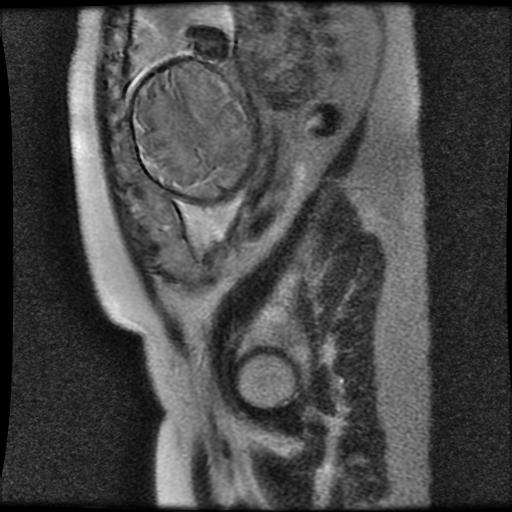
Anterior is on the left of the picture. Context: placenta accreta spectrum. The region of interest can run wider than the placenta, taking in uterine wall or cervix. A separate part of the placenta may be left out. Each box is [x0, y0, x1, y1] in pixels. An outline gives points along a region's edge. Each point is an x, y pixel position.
Sagittal MRI of the gravid uterus, single-shot TSE, slices from one side toward the other.
Image 1: placenta accreta region of interest, outline 124,106 130,156 153,192 175,213 191,250 202,261 228,237 218,274 208,283 191,289 168,286 140,258 118,181 113,144.
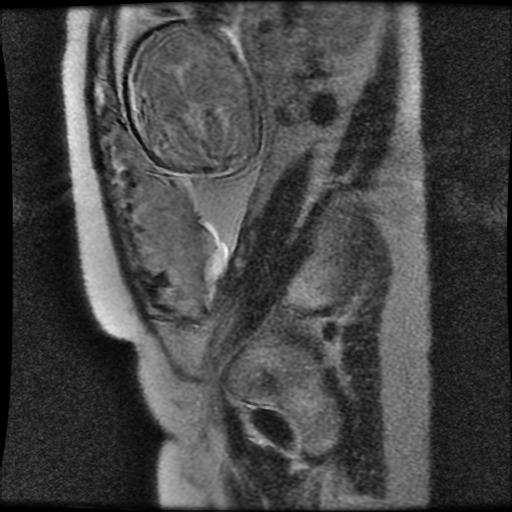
Image 2: region of interest, outline 113,90 116,115 135,152 184,191 209,228 213,245 202,271 206,311 199,316 159,312 125,253 104,153.
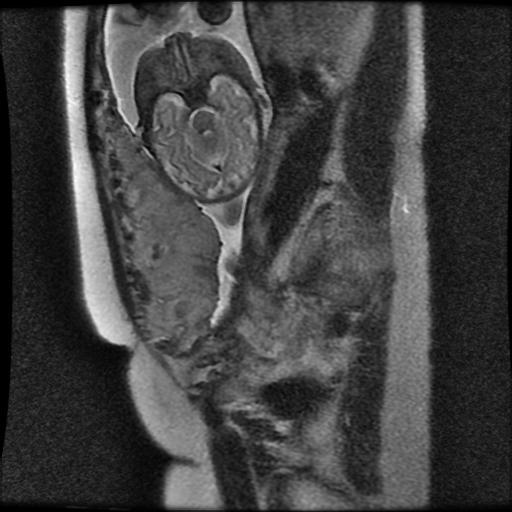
Image 3: region of interest, outline 109,94 165,185 204,212 218,235 214,327 232,310 244,254 233,348 222,373 192,372 160,350 135,307 99,151.
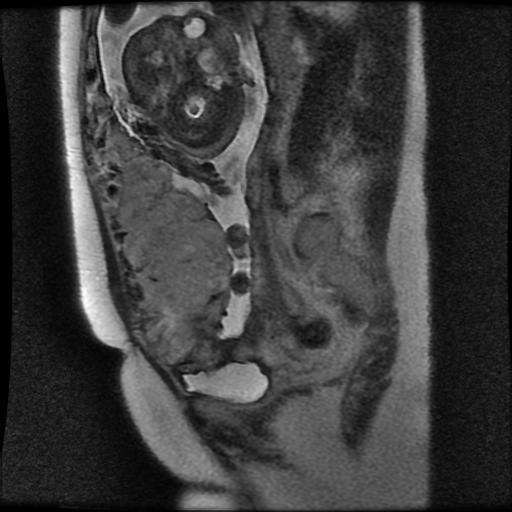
Image 4: region of interest, outline 102,104 129,139 164,166 171,187 200,200 221,232 229,263 218,337 241,334 255,298 248,190 250,163 264,131 261,219 282,302 279,342 266,355 188,375 165,364 139,336 89,158 92,121.
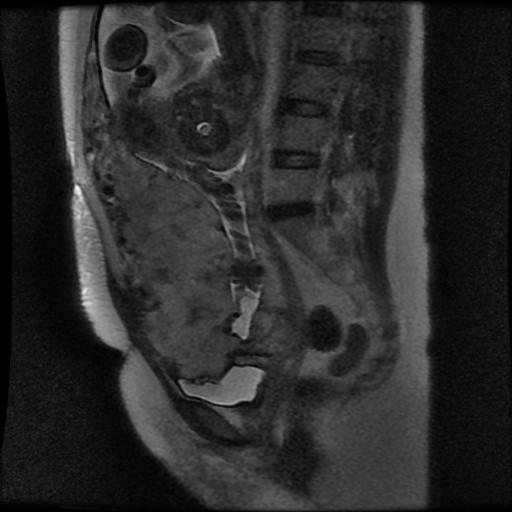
Image 5: region of interest, outline 97,141 117,141 136,160 197,189 224,227 230,251 228,329 247,340 263,295 262,263 247,221 257,148 262,220 294,287 302,323 292,361 233,364 219,380 200,381 160,359 98,193.
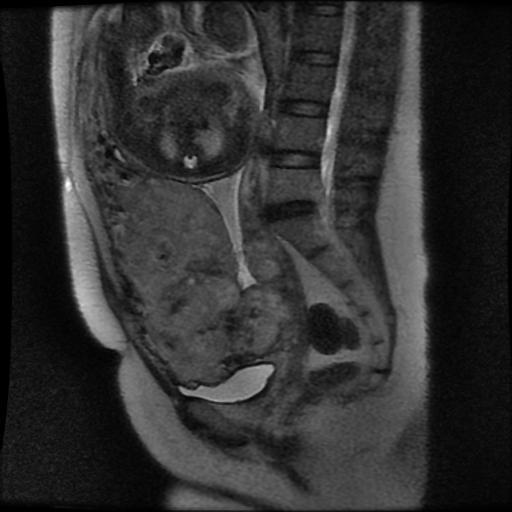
Image 6: region of interest, outline 264,123 263,199 270,230 304,293 303,356 286,368 243,367 216,385 193,388 174,380 142,340 98,198 98,129 136,173 198,191 214,207 240,289 254,283 242,240 241,181.
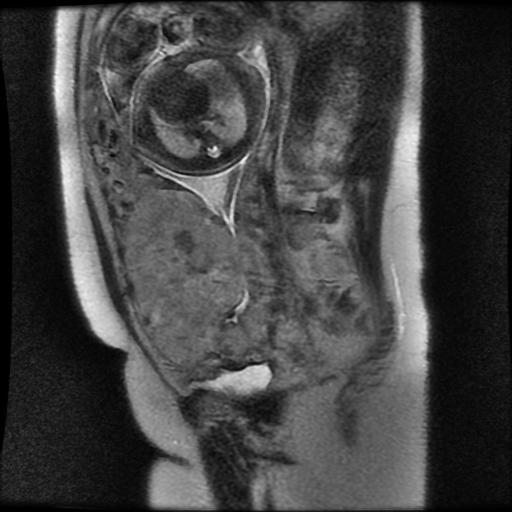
Image 7: region of interest, box [117, 151, 287, 382].
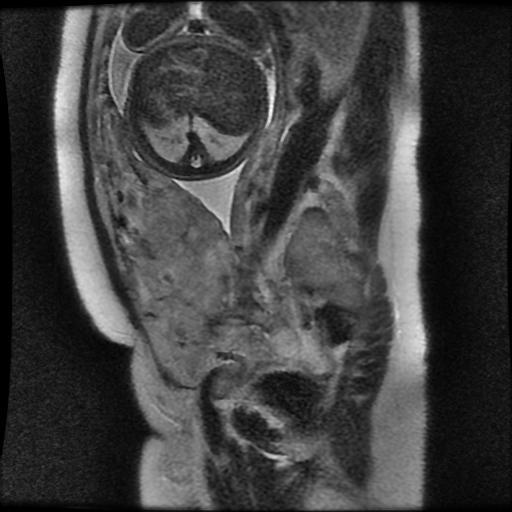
Image 8: region of interest, outline 274,125 282,132 245,311 195,346 154,326 136,294 115,230 118,178 133,156 195,198 231,235 238,178.
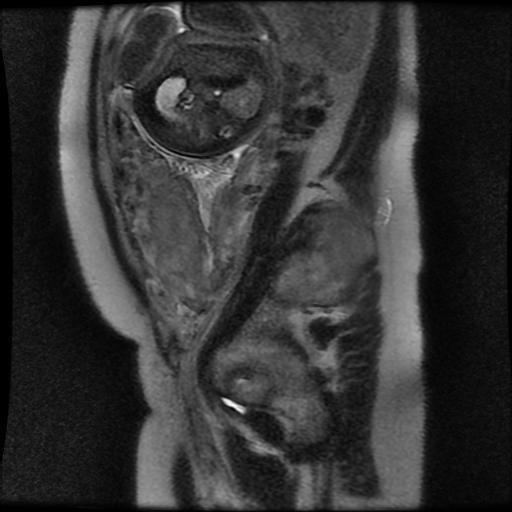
Image 9: region of interest, outline 276,130 272,166 228,300 198,308 171,293 142,259 139,225 145,189 160,172 182,179 197,203 200,235 211,268 211,211 253,144.
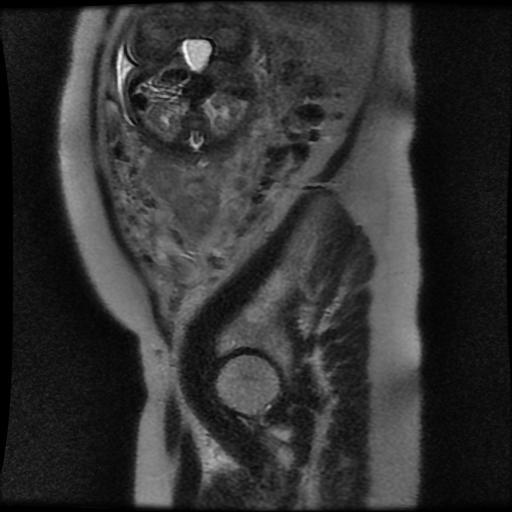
Image 10: region of interest, outline 261,126 272,130 259,181 223,249 143,249 117,199 121,168 150,153 201,171 241,149.
The region is largest on image 6.